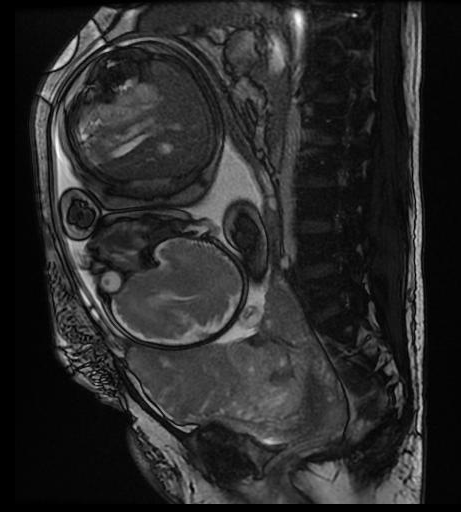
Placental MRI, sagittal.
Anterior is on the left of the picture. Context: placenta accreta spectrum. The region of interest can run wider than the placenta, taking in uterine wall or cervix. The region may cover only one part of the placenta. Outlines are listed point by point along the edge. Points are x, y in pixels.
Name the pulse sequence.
Balanced turbo field echo.
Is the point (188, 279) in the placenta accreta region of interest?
No, it lies outside the region.
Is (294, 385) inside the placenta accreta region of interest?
Yes, it is inside.
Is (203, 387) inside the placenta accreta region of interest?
Yes, it is inside.
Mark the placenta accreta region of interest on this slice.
Placenta accreta region of interest: outline (282, 273) (291, 274) (342, 386) (345, 424) (339, 435) (267, 442) (227, 423) (168, 418) (143, 392) (129, 352) (192, 352) (249, 341) (259, 329) (266, 289).